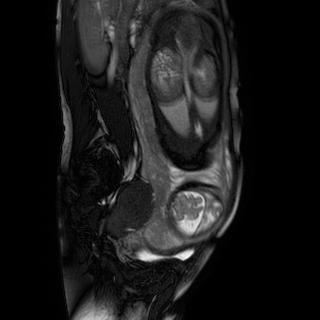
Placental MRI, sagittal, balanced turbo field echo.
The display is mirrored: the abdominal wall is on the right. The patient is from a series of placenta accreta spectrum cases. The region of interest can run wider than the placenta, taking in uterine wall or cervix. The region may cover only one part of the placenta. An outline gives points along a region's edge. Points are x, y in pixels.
Measurements: The placenta accreta region of interest fills about 4% of the picture.
Position of the placenta accreta region of interest: outline (142, 31) (130, 68) (128, 98) (142, 155) (140, 172) (154, 187) (153, 207) (143, 233) (149, 246) (159, 254) (176, 250) (183, 244) (175, 240) (163, 224) (161, 209) (169, 190) (167, 170) (157, 145) (142, 81) (142, 64) (148, 49) (147, 34).